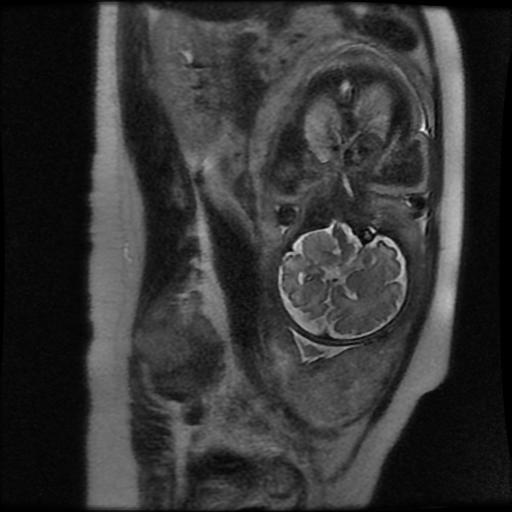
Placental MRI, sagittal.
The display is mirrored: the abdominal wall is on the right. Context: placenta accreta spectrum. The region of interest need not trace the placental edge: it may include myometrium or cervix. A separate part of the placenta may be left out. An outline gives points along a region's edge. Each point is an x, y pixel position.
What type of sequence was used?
Single-shot turbo spin echo.
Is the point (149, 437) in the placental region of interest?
No.
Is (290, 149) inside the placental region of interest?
No.
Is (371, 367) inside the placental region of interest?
Yes.
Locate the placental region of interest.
Placental region of interest: outline (263, 196) (259, 202) (265, 251) (259, 348) (266, 379) (274, 398) (298, 427) (333, 428) (359, 413) (393, 375) (417, 317) (426, 270) (397, 332) (333, 358) (299, 365) (270, 281) (277, 229) (269, 200).